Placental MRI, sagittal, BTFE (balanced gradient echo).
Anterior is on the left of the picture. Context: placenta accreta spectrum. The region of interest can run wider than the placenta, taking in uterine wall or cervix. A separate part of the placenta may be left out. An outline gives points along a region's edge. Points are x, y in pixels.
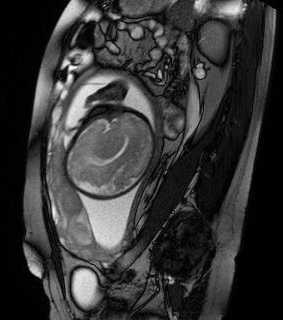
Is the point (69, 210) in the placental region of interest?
Yes, it is inside.
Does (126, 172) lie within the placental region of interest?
No.
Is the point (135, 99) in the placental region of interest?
No, it is outside.
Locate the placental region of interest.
Placental region of interest: outline (59, 138) (63, 176) (83, 207) (96, 243) (105, 250) (120, 242) (121, 254) (116, 261) (82, 259) (58, 240) (46, 185) (46, 158) (49, 147).